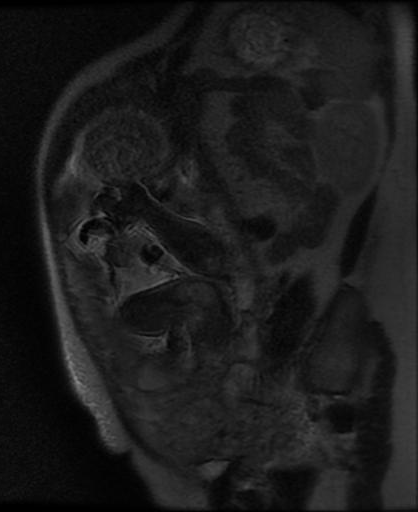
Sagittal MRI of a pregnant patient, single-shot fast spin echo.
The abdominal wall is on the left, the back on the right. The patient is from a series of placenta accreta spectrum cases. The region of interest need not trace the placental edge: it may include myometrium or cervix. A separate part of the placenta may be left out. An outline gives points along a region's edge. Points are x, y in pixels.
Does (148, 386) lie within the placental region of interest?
Yes, it lies within the region.
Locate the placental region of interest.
Placental region of interest: outline 213,189 237,213 268,287 258,422 230,450 182,459 159,448 119,397 96,354 67,262 88,261 101,313 122,337 173,366 217,371 228,364 238,308 235,271 210,223.